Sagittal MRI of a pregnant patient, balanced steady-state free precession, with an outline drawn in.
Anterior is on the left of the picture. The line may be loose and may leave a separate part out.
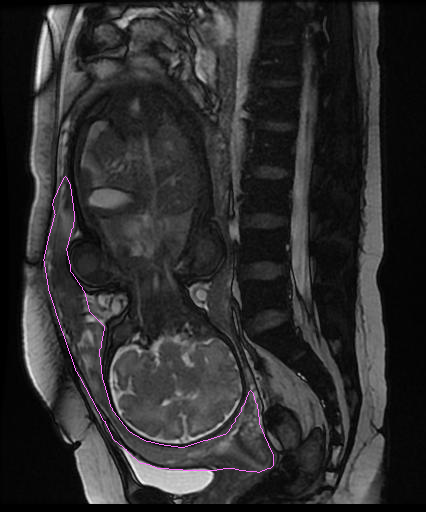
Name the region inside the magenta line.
The region of interest for placenta accreta. It spans about 55% of the picture's height.